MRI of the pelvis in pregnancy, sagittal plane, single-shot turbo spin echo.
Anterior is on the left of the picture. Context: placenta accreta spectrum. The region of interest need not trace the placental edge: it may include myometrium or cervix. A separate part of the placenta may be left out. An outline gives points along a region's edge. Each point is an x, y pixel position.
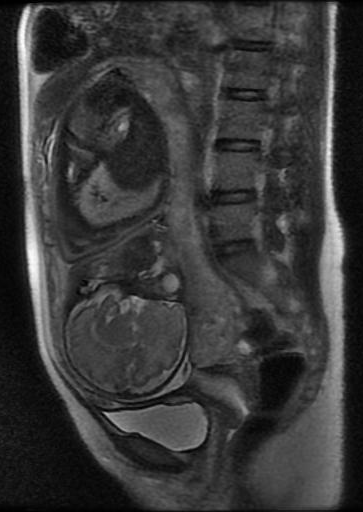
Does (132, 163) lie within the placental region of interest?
No, it is outside.
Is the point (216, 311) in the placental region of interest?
Yes, it is inside.
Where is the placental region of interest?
Placental region of interest: outline 136,55 161,57 179,80 198,161 196,198 204,234 214,264 244,303 235,340 208,371 236,363 252,377 256,391 252,407 239,427 226,431 212,409 185,393 193,375 190,311 185,271 167,260 172,176 169,135 152,101 117,58.